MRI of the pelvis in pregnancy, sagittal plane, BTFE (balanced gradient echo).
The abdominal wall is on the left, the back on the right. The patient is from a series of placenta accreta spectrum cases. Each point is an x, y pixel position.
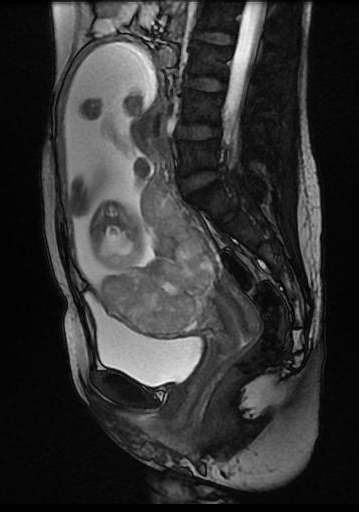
Position of the maternal vertebral body: (208, 58).
Position of the amniotic fluid: (98, 76) and (90, 148).
Position of the placenta: (165, 243).
Position of the maternal bladder: (154, 365).
Position of the subcutaneous fat: (281, 442).